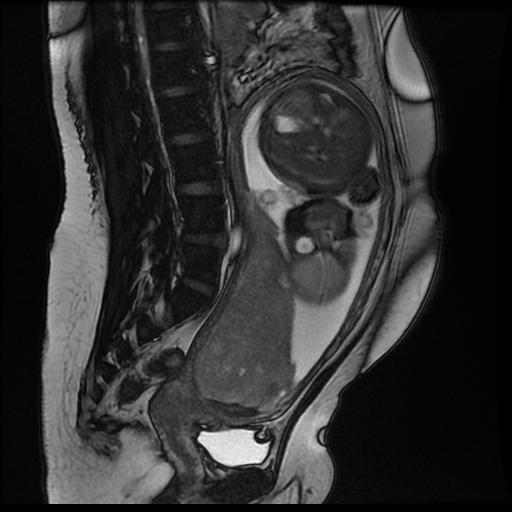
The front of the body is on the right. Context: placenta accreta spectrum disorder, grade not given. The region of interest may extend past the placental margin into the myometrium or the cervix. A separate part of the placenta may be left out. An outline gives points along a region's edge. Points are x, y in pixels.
Sagittal MRI of the gravid uterus, two sequences at about the same level.
Image 1, balanced steady-state free precession: region of interest for placenta accreta, outline (254, 207) (244, 215) (223, 295) (181, 371) (151, 399) (150, 415) (162, 434) (271, 418) (292, 398) (291, 289) (275, 225).
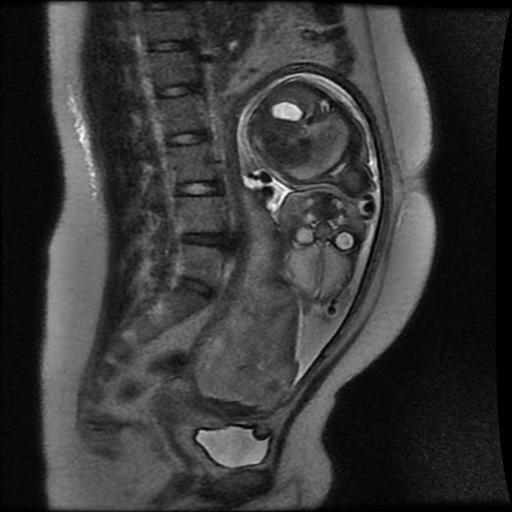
Image 2, single-shot turbo spin echo: region of interest, outline (243, 187) (230, 188) (242, 234) (238, 269) (192, 348) (187, 376) (198, 402) (229, 419) (262, 418) (281, 402) (292, 379) (297, 319) (291, 295) (272, 279) (270, 214).